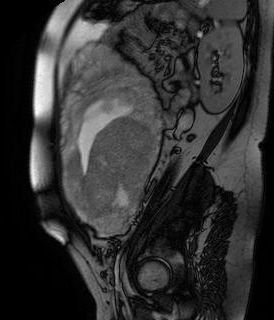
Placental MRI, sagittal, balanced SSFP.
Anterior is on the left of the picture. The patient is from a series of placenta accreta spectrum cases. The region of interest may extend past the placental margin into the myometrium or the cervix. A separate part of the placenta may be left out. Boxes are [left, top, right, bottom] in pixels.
{"placenta accreta region of interest": "box [63, 114, 161, 236]"}
From top to bottom the region covers roughly 40% of the picture. It is at most about 50% as thick as it is long.